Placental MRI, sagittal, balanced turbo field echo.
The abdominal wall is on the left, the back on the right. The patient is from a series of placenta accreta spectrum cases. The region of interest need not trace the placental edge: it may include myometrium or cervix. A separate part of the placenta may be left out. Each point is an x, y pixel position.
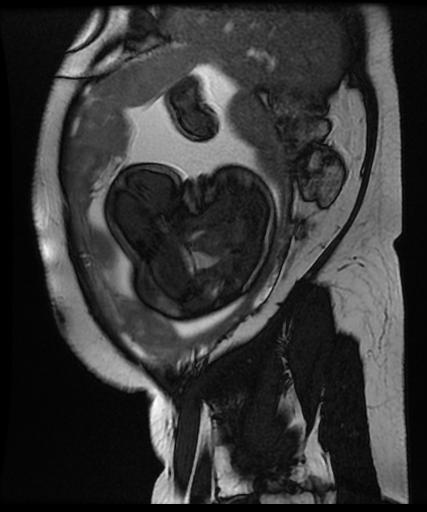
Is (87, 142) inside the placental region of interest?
Yes.
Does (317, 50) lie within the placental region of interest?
No, it lies outside the region.